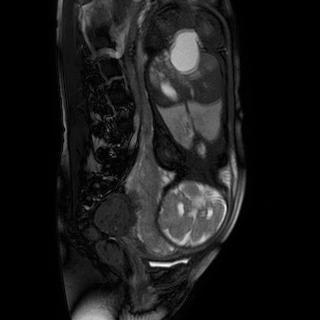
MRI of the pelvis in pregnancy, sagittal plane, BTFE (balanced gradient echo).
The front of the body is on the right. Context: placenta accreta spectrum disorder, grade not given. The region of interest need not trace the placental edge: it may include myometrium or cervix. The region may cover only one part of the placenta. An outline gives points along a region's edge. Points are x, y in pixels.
Placenta accreta region of interest: outline 145,103 139,149 133,168 124,182 125,193 133,201 136,210 136,219 133,228 124,237 129,249 145,257 170,258 179,253 159,237 152,221 159,178 153,162 150,113.
The region is at most about 20% as thick as it is long.